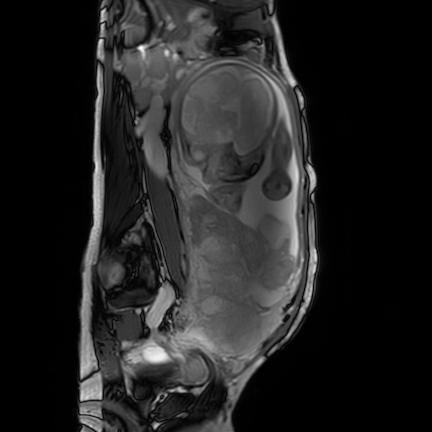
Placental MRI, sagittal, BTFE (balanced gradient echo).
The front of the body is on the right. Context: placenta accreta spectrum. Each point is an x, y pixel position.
Fetal brain: (203, 87).
Paraspinal muscle: (121, 98) and (124, 174).
Fetal face or neck: (212, 168).
Iliopsoas muscle: (166, 237).
Placenta: (253, 255).
Maternal bladder: (152, 351).
Gluteal muscle: (109, 367).